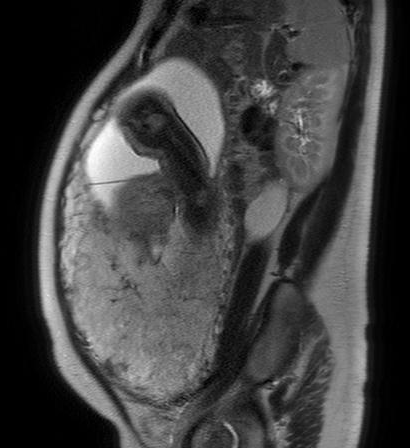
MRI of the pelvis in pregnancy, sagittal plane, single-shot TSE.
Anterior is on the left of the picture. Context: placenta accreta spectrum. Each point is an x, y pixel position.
Position of the maternal bowel: (195, 44) and (257, 129).
Position of the amniotic fluid: (203, 111).
Position of the paraspinal muscle: (324, 204).
Position of the fetal limb: (199, 216).
Position of the placenta: (204, 276).
Position of the subcutaneous fat: (333, 295).
Position of the iliopsoas muscle: (243, 334).
Position of the gluteal muscle: (308, 398).